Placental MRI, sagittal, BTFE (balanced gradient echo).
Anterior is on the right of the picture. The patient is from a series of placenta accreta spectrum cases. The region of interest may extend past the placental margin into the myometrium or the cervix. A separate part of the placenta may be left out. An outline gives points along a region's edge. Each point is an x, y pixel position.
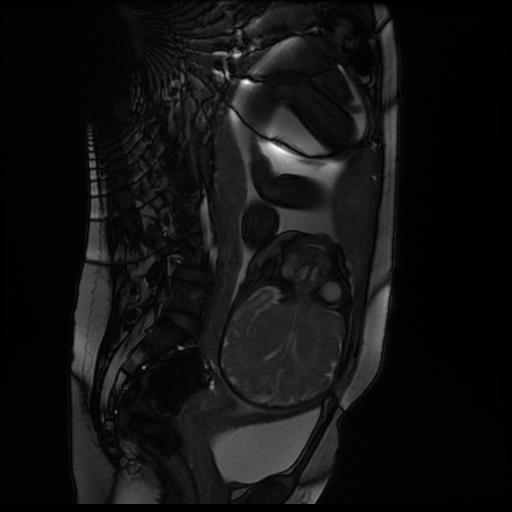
- The placenta accreta region of interest spans about 30% of the picture's height.
- It takes up about 2% of the picture's area.
Placenta accreta region of interest: outline (367, 147) (342, 178) (335, 202) (340, 237) (354, 270) (356, 308) (367, 287) (380, 182) (380, 159).